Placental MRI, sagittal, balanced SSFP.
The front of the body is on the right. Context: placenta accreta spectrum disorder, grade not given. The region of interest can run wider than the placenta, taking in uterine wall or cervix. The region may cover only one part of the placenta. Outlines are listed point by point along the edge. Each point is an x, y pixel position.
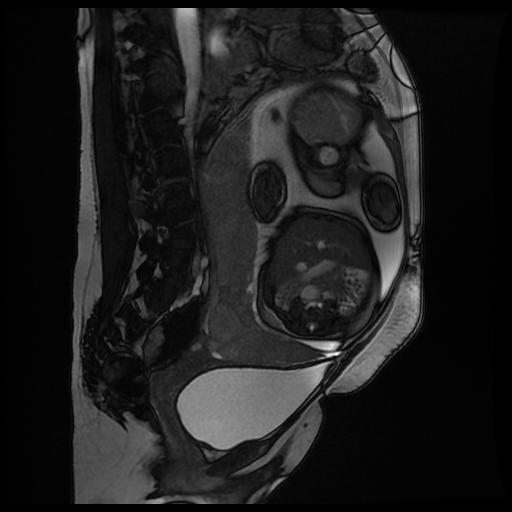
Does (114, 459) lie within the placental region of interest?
No, it is outside.
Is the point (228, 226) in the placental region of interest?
Yes, it lies within the region.
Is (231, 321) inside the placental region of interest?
Yes, it lies within the region.
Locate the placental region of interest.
Placental region of interest: outline (248, 102) (211, 144) (202, 193) (210, 262) (205, 316) (194, 339) (155, 371) (150, 392) (165, 401) (211, 367) (299, 366) (328, 358) (321, 349) (272, 335) (255, 319) (257, 234) (244, 196).